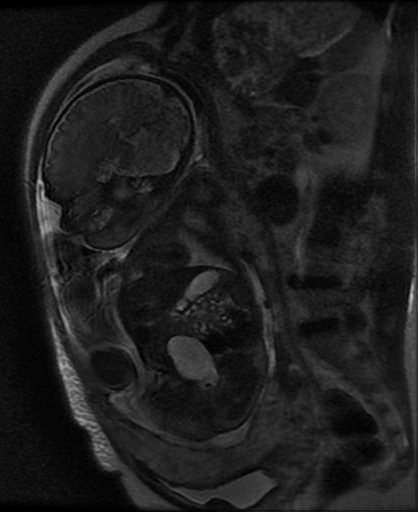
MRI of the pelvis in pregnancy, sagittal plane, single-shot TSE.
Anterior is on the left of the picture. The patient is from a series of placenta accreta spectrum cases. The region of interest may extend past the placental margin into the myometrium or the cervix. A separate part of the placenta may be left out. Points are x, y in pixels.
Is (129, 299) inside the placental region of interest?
No, it is outside.
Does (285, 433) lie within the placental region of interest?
Yes, it lies within the region.
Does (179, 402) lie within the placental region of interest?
No, it is outside.